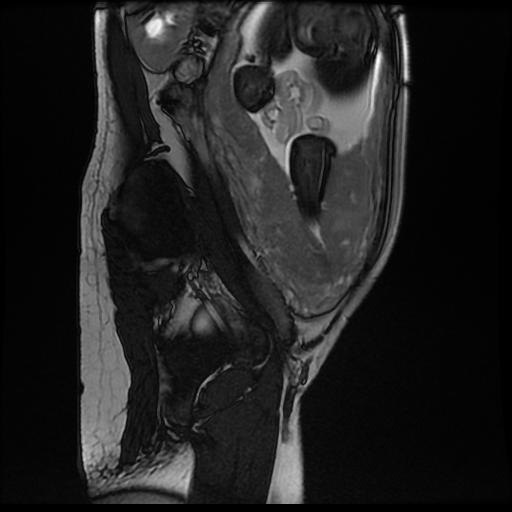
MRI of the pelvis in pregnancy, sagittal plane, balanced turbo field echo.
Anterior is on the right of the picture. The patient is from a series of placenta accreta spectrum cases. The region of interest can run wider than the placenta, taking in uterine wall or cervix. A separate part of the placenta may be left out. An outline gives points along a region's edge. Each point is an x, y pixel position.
Measurements: The placenta accreta region of interest spans about 60% of the picture's height.
Placenta accreta region of interest: outline 237,21 230,21 209,74 204,111 207,138 249,245 295,314 305,317 334,305 354,284 372,253 384,202 386,150 384,143 373,141 353,147 334,162 320,227 326,239 325,253 300,219 286,177 228,91 229,69 239,40.